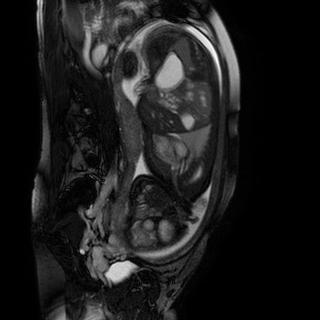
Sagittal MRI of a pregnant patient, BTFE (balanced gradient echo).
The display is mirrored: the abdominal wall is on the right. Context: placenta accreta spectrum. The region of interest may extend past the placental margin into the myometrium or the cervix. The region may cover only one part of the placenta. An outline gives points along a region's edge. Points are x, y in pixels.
Position of the placental region of interest: outline 115,87 115,109 121,136 123,173 111,215 110,242 111,245 116,248 129,251 120,226 123,215 124,198 142,138 138,118 134,109 129,101.
From top to bottom the region covers roughly 50% of the picture. It fills about 2% of the picture.